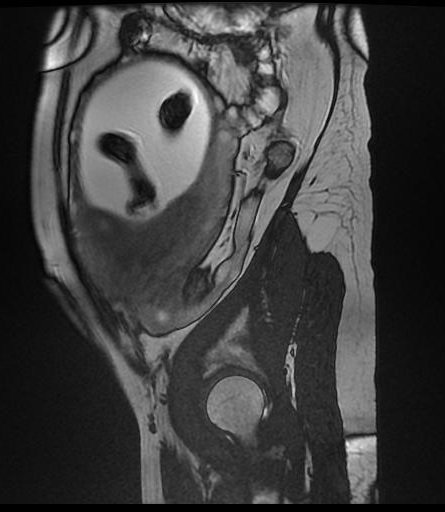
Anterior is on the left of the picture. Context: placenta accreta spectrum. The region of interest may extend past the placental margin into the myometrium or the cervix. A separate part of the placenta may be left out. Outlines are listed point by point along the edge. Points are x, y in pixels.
Placental MRI, sagittal, balanced turbo field echo.
The placental region of interest spans about 30% of the picture's height.
Position of the placental region of interest: outline 217,181 232,185 231,203 184,284 180,312 151,330 110,306 84,269 69,205 77,201 139,220 188,188.